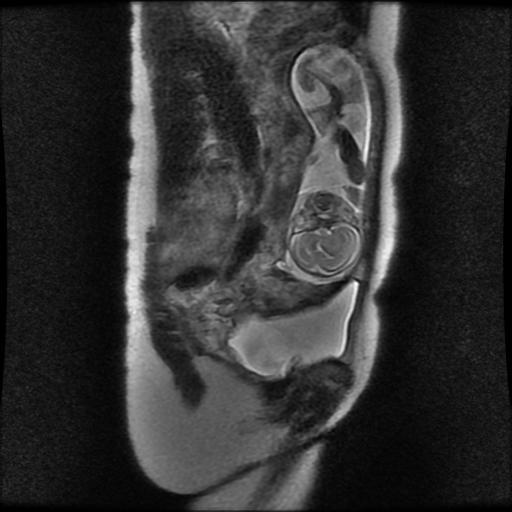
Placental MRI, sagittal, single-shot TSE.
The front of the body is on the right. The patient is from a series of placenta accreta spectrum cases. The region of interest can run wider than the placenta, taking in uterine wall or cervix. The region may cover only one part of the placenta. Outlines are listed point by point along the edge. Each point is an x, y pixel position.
The placenta accreta region of interest spans about 20% of the picture's height.
Placenta accreta region of interest: outline (286, 212) (239, 273) (240, 298) (251, 310) (268, 319) (305, 307) (320, 306) (350, 276) (319, 285) (284, 274) (276, 262) (285, 250).